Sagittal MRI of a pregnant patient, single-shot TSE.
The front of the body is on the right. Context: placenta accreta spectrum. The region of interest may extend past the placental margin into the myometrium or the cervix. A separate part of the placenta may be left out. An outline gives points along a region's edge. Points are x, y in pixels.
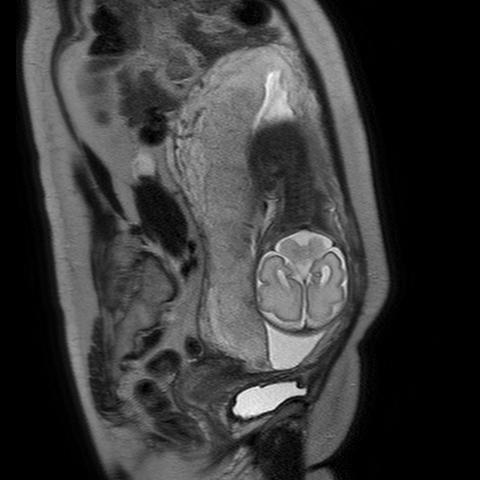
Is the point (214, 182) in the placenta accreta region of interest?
Yes, it lies within the region.
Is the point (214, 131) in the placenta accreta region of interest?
Yes, it is inside.
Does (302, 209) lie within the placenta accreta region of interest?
No, it lies outside the region.
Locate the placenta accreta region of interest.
Placenta accreta region of interest: outline (267, 43) (232, 50) (210, 64) (190, 88) (165, 143) (172, 177) (206, 250) (197, 329) (208, 353) (174, 378) (172, 396) (181, 408) (200, 410) (239, 385) (271, 377) (253, 293) (244, 150) (273, 64).